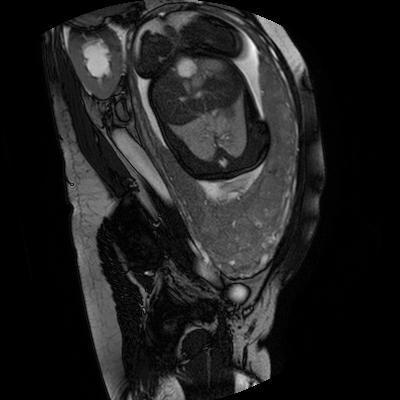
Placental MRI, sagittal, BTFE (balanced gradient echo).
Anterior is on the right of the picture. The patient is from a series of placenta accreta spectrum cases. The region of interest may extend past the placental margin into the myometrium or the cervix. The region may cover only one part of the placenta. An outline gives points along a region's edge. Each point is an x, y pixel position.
- The region of interest for placenta accreta spans about 55% of the picture's height.
Position of the region of interest for placenta accreta: outline (267, 49) (260, 49) (260, 70) (271, 134) (268, 163) (239, 201) (223, 205) (210, 200) (156, 144) (166, 183) (182, 215) (217, 270) (229, 278) (251, 275) (273, 257) (290, 222) (298, 183) (295, 104) (277, 56).